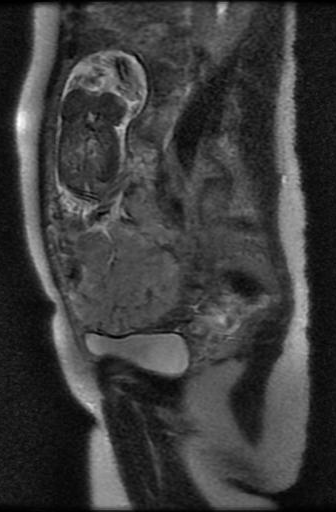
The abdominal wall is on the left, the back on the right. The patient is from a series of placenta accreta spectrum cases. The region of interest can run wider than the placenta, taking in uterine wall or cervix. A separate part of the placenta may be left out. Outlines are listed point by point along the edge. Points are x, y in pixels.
MRI of the pelvis in pregnancy, sagittal plane, single-shot turbo spin echo (ssh-TSE).
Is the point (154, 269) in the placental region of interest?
Yes, it is inside.
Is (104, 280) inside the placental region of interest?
Yes, it is inside.
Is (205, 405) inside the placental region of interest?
No, it lies outside the region.
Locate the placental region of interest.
Placental region of interest: outline 135,178 149,187 160,211 191,235 222,290 227,307 211,326 108,337 91,333 74,317 55,234 58,229 70,240 97,230 108,239 114,219 133,222 124,193.